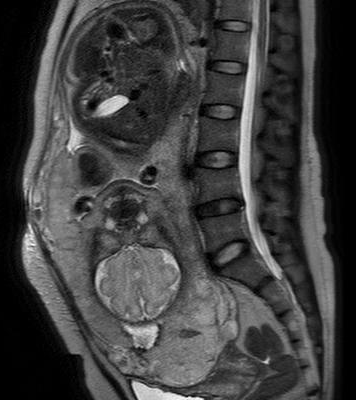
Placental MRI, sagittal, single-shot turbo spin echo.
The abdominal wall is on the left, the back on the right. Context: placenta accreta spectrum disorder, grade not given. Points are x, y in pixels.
Fetal trunk: (90, 61).
Maternal vertebral body: (209, 94).
Placenta: (172, 140).
Fetal limb: (91, 174).
Fetal brain: (138, 288).